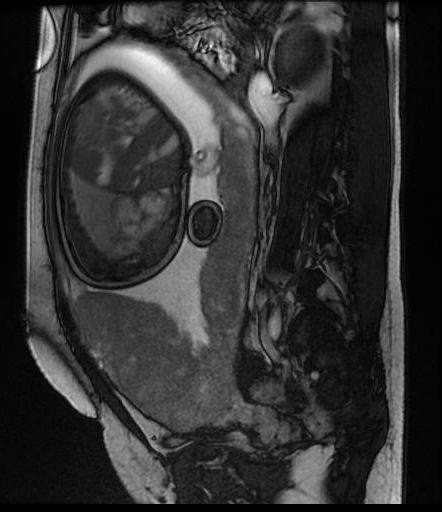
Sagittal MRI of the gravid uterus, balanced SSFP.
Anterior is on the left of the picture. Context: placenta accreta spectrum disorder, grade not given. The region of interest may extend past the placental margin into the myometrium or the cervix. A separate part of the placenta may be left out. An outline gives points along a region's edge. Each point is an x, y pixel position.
Position of the placenta accreta region of interest: outline (220, 111) (254, 124) (260, 165) (253, 264) (233, 366) (237, 396) (222, 423) (191, 433) (167, 429) (117, 385) (77, 329) (75, 303) (86, 291) (144, 302) (178, 326) (188, 355) (209, 339) (202, 270) (224, 225).
- The region takes up about 10% of the picture's area.